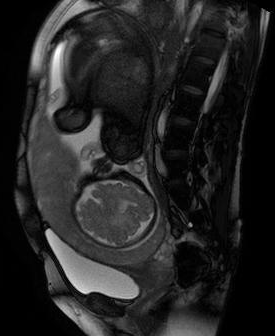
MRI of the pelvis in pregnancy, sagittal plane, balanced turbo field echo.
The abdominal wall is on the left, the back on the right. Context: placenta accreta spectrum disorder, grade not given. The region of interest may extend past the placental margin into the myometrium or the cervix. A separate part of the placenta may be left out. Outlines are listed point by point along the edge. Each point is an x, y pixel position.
Placental region of interest: outline (42, 115) (46, 116) (54, 132) (76, 157) (69, 202) (76, 230) (88, 243) (104, 250) (130, 251) (147, 243) (157, 229) (163, 210) (174, 244) (170, 277) (150, 288) (140, 285) (123, 268) (96, 260) (70, 246) (47, 223) (39, 210) (30, 183) (27, 162) (31, 123).
- The region takes up about 8% of the picture's area.
- From top to bottom the region covers roughly 50% of the picture.